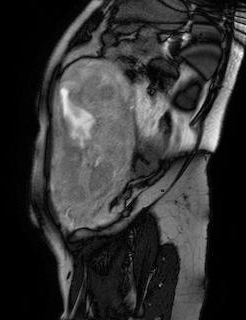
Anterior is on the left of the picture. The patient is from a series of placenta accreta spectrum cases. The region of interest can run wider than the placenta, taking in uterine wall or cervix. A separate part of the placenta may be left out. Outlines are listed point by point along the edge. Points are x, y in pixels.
Sagittal MRI of the gravid uterus, balanced SSFP.
- The region of interest for placenta accreta is at most about 40% as thick as it is long.
Region of interest for placenta accreta: outline 90,57 110,60 129,82 135,104 133,154 127,182 96,225 72,230 64,227 51,202 50,97 54,88 60,99 61,129 75,138 80,148 91,137 95,118 70,100 61,75 73,61.